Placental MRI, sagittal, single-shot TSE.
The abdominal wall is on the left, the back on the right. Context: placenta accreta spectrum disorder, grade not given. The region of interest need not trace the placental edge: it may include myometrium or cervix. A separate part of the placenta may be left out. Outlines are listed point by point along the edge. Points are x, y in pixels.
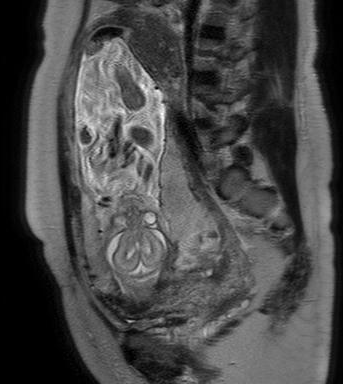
The placental region of interest fills about 11% of the picture. From top to bottom the region covers roughly 50% of the picture.
Placental region of interest: outline 173,116 207,193 224,216 245,257 251,277 249,291 209,313 125,316 113,310 94,290 83,254 78,195 70,163 72,160 78,169 83,188 96,208 104,257 119,290 128,298 143,301 153,294 169,253 169,243 159,219 160,163 166,144 166,129.